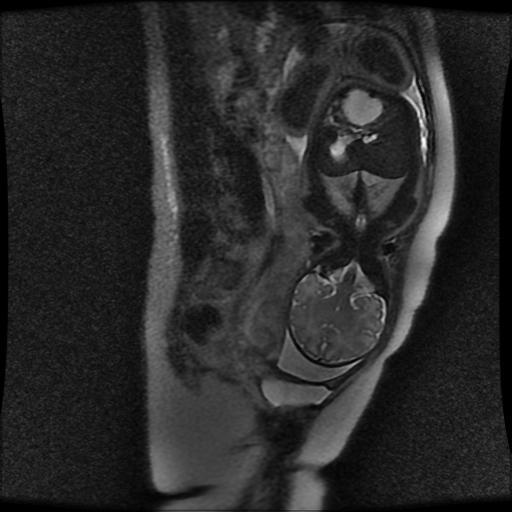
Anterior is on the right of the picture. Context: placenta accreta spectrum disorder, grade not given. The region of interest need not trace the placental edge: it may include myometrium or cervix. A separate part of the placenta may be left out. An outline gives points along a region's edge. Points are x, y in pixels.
MRI of the pelvis in pregnancy, sagittal plane, single-shot fast spin echo.
Placental region of interest: outline 273,97 264,101 261,129 267,175 275,192 277,232 272,255 238,310 236,329 244,361 264,376 281,341 288,281 308,249 307,224 297,200 297,159 276,124.
- At its thickest the region measures about 15% of its long extent.